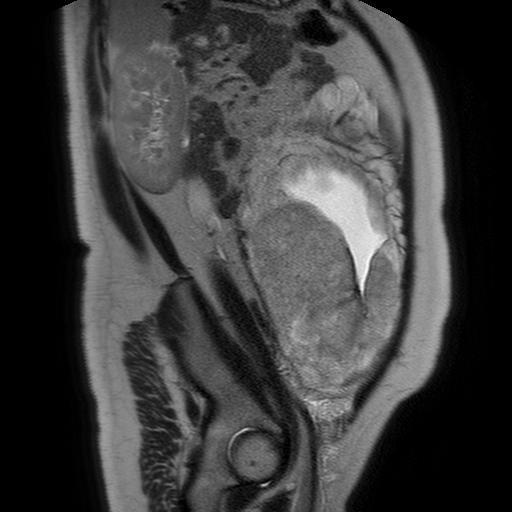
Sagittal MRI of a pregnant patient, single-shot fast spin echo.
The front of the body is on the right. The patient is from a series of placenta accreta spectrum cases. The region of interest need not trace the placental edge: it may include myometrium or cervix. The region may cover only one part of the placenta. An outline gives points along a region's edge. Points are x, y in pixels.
{"placenta accreta region of interest": "outline 271,187 240,206 240,226 244,261 273,327 278,360 304,393 349,393 373,373 392,335 404,289 399,247 391,234 379,246 363,295 354,289 340,229 311,204"}
The region fills about 8% of the picture. It is at most about 50% as thick as it is long.